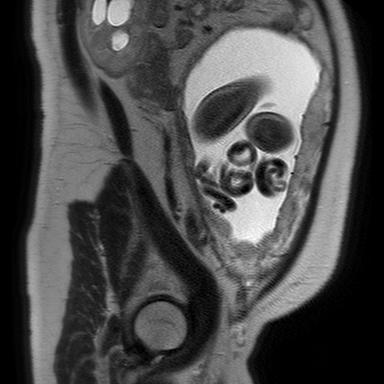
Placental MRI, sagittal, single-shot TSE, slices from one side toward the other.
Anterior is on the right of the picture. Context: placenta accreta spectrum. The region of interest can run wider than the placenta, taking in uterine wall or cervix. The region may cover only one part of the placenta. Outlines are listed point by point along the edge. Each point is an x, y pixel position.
Image 1: placenta accreta region of interest, outline 325,69 320,90 303,119 302,150 296,160 295,177 290,183 287,199 277,214 278,228 274,234 258,246 249,241 236,244 228,225 204,209 213,249 230,277 253,280 276,265 299,231 311,197 334,102 333,84.
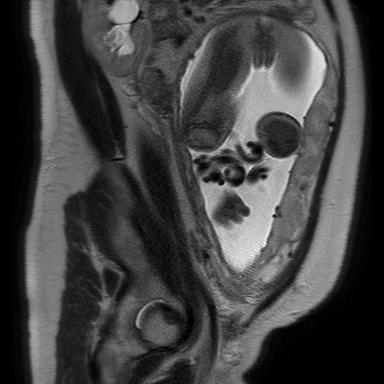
Image 2: region of interest, outline 329,62 327,77 306,118 304,144 283,202 268,238 245,276 267,281 277,278 286,272 301,244 313,189 339,105 340,82.
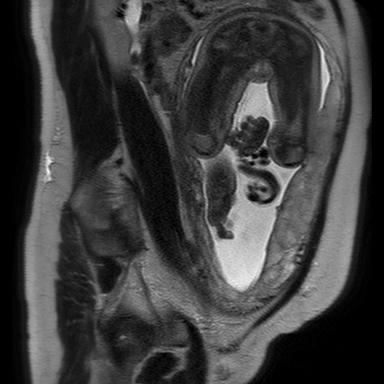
Image 3: region of interest, outline 320,34 317,35 325,48 331,77 321,113 318,153 303,165 284,199 263,273 244,292 225,283 225,291 246,311 263,306 299,265 312,234 343,124 345,89 340,68 333,51.
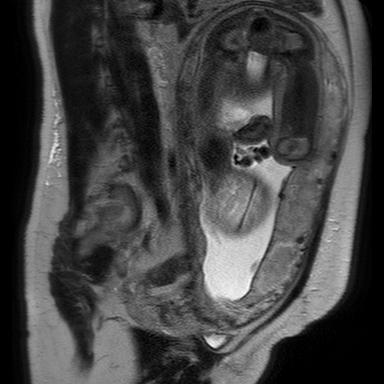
Image 4: region of interest, outline 317,32 325,85 317,144 307,161 295,168 288,179 272,242 248,294 227,302 243,314 268,311 295,272 318,213 326,177 347,116 344,72 331,42.
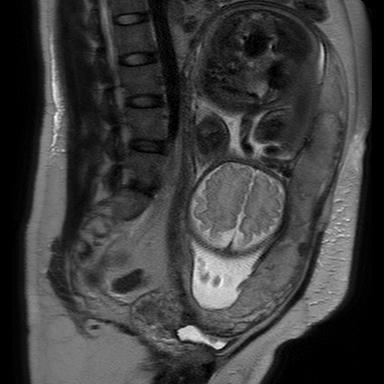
Image 5: region of interest, outline 324,41 325,79 313,128 294,167 290,226 229,307 213,311 198,308 189,291 191,255 185,238 177,233 175,259 182,294 191,316 206,331 218,336 231,336 257,324 286,299 304,271 311,240 345,140 347,88 344,70 336,52.
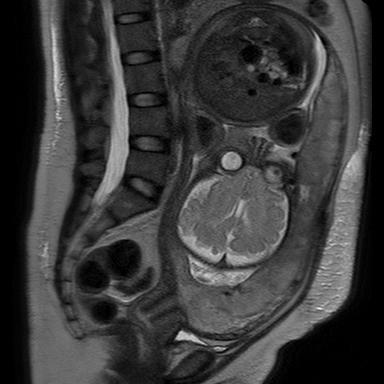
Image 6: region of interest, outline 327,42 327,71 315,103 310,132 296,161 297,193 292,228 281,251 267,266 237,287 206,288 198,285 189,274 186,258 174,239 169,204 159,223 162,279 153,291 141,295 129,305 130,319 142,332 156,333 186,324 201,335 216,340 230,339 261,323 297,292 306,273 323,208 334,188 346,125 347,81.
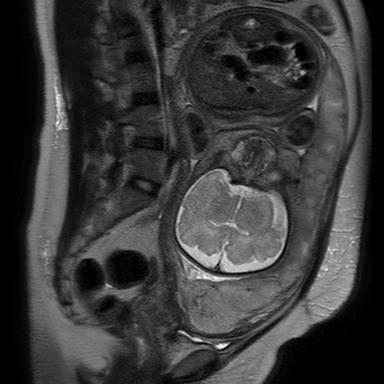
Image 7: region of interest, outline 328,46 320,119 302,164 299,220 282,260 263,276 246,280 193,280 179,269 172,239 164,230 162,277 152,291 138,296 135,310 146,332 184,328 207,337 236,335 282,304 307,274 345,141 345,92.
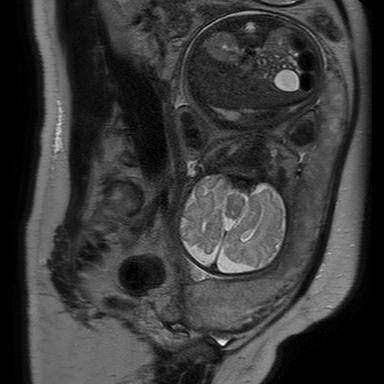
Image 8: region of interest, outline 327,49 327,78 320,100 321,120 304,168 285,260 270,275 256,280 182,283 184,318 197,329 216,334 235,332 260,319 287,295 309,263 342,142 346,109 347,92 340,65 333,52.
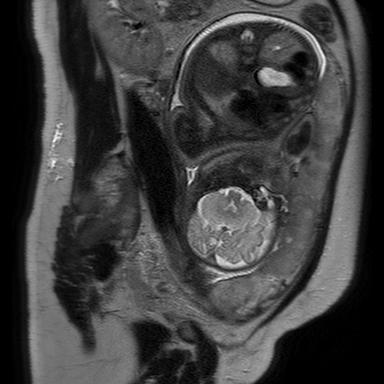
Image 9: region of interest, outline 326,50 329,66 315,100 317,137 294,179 284,243 250,274 204,288 206,300 218,314 238,320 278,300 314,247 345,118 343,75.
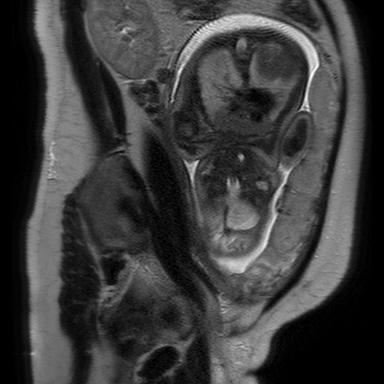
Image 10: region of interest, outline 324,52 320,55 309,91 314,138 307,159 294,171 268,249 252,267 232,276 230,288 233,296 259,298 264,295 288,271 311,232 338,114 338,84 331,61.
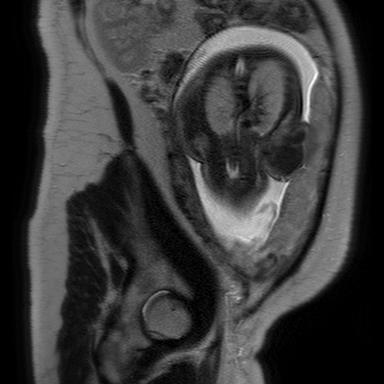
Image 11: region of interest, outline 331,68 320,74 309,108 310,123 316,132 316,149 310,163 285,194 282,213 262,250 293,251 311,224 322,193 336,121 338,85.
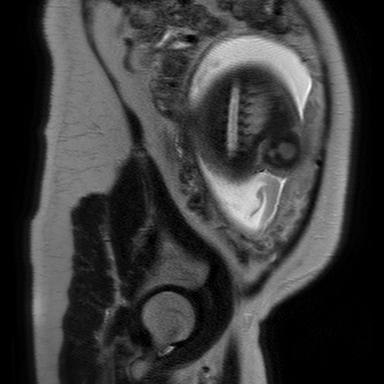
Image 12: region of interest, outline 321,78 313,87 307,102 306,135 310,154 290,176 281,205 268,231 275,239 293,235 311,198 323,155 327,119 328,90.
The region is largest on image 6.